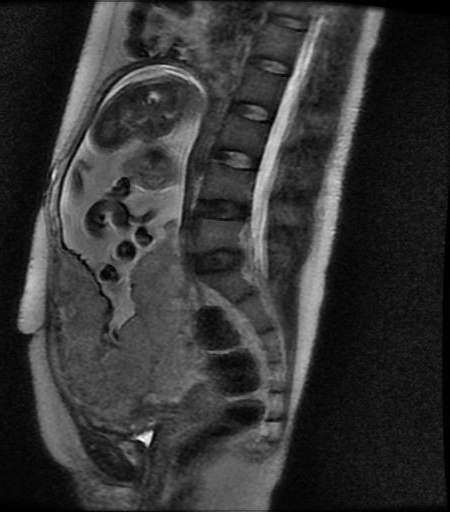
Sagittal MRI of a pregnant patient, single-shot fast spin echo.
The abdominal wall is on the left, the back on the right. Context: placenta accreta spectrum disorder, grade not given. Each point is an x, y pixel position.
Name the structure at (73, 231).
Amniotic fluid.
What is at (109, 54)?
Subcutaneous fat.
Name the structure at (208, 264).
Maternal vertebral body.
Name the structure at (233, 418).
Rectum or sigmoid colon.